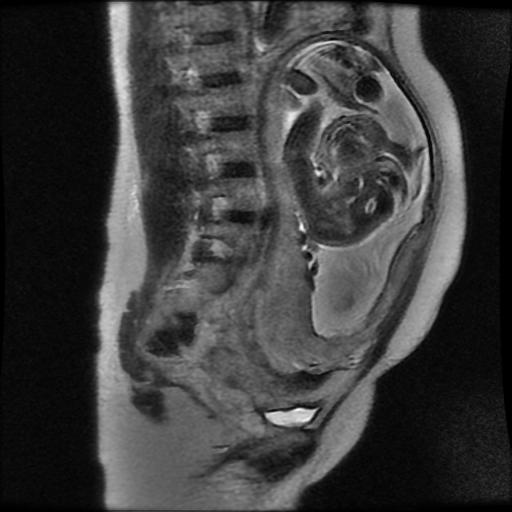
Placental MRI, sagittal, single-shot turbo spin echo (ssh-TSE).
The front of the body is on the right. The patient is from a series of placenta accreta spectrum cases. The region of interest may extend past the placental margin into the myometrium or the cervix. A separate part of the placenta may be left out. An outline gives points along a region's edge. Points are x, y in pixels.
- The placenta accreta region of interest takes up about 5% of the picture's area.
Position of the placenta accreta region of interest: outline 277,92 262,103 261,111 275,231 250,295 246,328 259,362 279,377 302,381 334,374 366,353 412,264 421,242 422,222 359,326 337,338 316,334 307,315 313,288 298,248 293,204 278,153.